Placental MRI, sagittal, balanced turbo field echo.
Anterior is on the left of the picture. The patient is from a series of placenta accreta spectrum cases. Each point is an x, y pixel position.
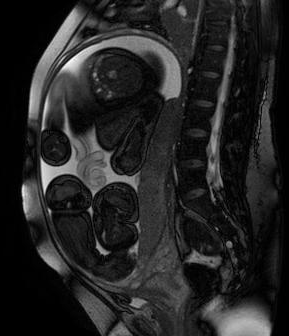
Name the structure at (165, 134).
Placenta.
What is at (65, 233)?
Fetal limb.